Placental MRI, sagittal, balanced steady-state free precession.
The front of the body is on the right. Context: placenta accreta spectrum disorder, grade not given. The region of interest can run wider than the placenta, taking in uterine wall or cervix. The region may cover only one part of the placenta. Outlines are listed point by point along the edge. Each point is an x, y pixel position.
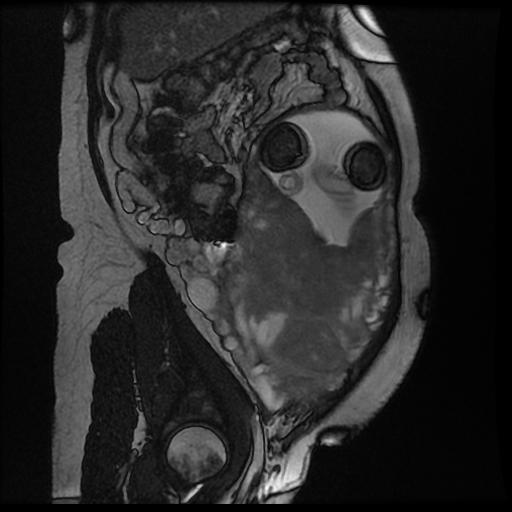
The placenta accreta region of interest fills about 10% of the picture.
{"placenta accreta region of interest": "outline (252, 156) (225, 261) (218, 323) (246, 377) (266, 399) (283, 402) (339, 379) (378, 332) (392, 268) (389, 192) (359, 216) (347, 247) (319, 243)"}